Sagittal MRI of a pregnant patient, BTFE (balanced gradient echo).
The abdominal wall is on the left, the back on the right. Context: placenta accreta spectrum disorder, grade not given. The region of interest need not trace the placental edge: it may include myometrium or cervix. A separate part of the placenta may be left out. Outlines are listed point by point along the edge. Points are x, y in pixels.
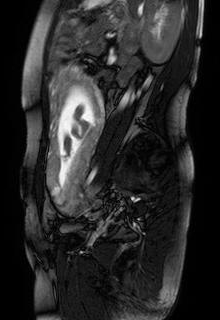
The placenta accreta region of interest spans about 30% of the picture's height. It takes up about 4% of the picture's area.
{"placenta accreta region of interest": "outline (94, 126) (99, 127) (101, 130) (90, 159) (90, 166) (83, 180) (85, 190) (84, 207) (72, 217) (64, 216) (56, 209) (46, 185) (50, 139) (54, 136) (56, 141) (56, 182) (61, 188) (78, 147)"}